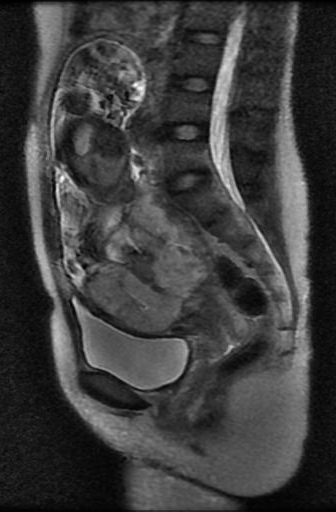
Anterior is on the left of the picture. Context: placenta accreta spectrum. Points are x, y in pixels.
Sagittal MRI of a pregnant patient, single-shot fast spin echo.
{"maternal vertebral body": "(185, 40)", "fetal trunk": "(109, 141)", "placenta": "(103, 290)", "cervix": "(205, 319)", "maternal bladder": "(151, 365)", "subcutaneous fat": "(254, 420) and (229, 464)"}